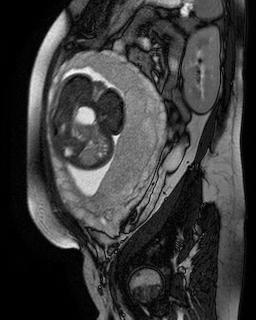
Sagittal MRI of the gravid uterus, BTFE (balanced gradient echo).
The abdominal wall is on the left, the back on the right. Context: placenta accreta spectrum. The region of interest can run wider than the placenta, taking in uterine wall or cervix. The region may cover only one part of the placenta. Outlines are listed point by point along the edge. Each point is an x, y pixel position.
Measurements: The placental region of interest takes up about 9% of the picture's area. At its thickest the region measures about 25% of its long extent.
Position of the placental region of interest: outline 93,50 114,52 143,73 163,100 166,118 164,144 144,194 133,208 121,210 95,226 80,221 80,206 97,194 109,169 122,137 127,105 125,92 90,65 64,69 75,54.